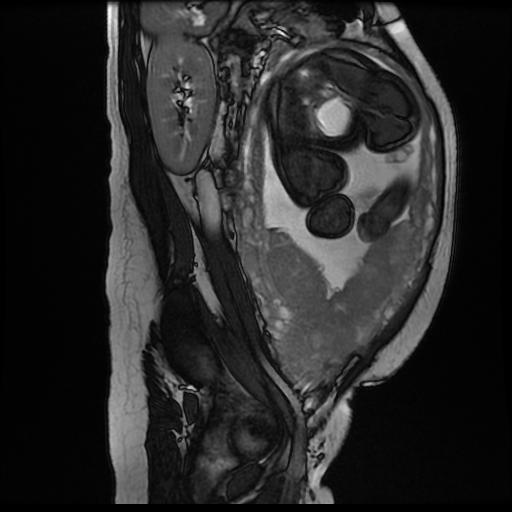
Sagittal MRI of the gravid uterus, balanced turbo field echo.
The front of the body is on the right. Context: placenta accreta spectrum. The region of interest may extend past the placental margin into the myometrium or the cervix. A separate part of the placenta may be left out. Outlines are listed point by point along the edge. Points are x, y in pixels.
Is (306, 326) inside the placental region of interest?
Yes.
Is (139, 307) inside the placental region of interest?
No.
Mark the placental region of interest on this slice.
Placental region of interest: outline (250, 175) (234, 199) (236, 245) (275, 363) (306, 395) (334, 383) (352, 356) (366, 354) (399, 309) (432, 240) (432, 200) (418, 186) (413, 216) (373, 247) (343, 291) (324, 300) (323, 279) (310, 259) (261, 226) (259, 181).